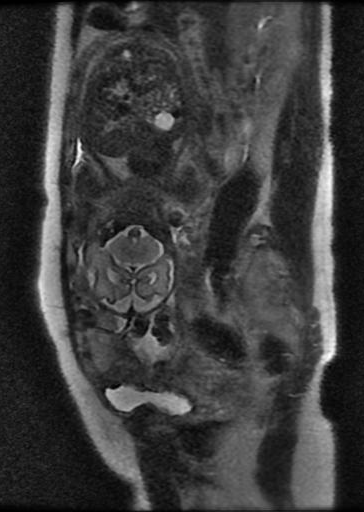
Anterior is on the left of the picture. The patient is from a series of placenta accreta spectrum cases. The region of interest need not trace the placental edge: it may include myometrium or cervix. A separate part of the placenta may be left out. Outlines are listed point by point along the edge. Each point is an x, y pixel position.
Sagittal MRI of the gravid uterus, single-shot turbo spin echo.
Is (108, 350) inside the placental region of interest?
Yes.
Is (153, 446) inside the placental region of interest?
No, it is outside.
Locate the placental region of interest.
Placental region of interest: outline (210, 197) (204, 296) (192, 316) (200, 345) (247, 369) (246, 385) (240, 398) (225, 407) (197, 408) (190, 404) (185, 393) (176, 389) (137, 391) (135, 386) (128, 387) (121, 382) (115, 389) (104, 385) (96, 376) (76, 316) (70, 252) (73, 248) (76, 266) (84, 275) (92, 298) (114, 322) (118, 334) (143, 361) (158, 365) (177, 349) (185, 333) (180, 303) (178, 238).